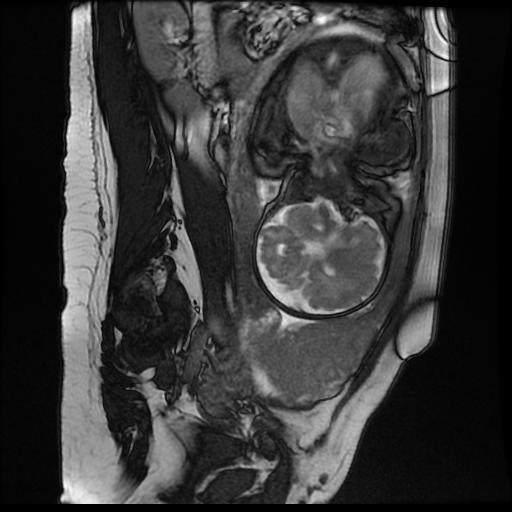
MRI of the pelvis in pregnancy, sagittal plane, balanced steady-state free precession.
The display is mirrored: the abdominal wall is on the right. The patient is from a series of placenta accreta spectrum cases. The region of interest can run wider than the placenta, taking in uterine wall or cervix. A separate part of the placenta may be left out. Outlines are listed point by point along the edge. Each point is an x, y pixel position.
{"region of interest for placenta accreta": "outline (235, 130) (227, 184) (245, 368) (263, 403) (308, 409) (339, 390) (371, 348) (392, 310) (407, 271) (414, 196) (382, 294) (365, 316) (349, 323) (344, 319) (304, 325) (276, 337) (278, 313) (260, 299) (249, 280) (246, 240) (256, 218) (256, 191) (241, 135)"}
The region takes up about 6% of the picture's area.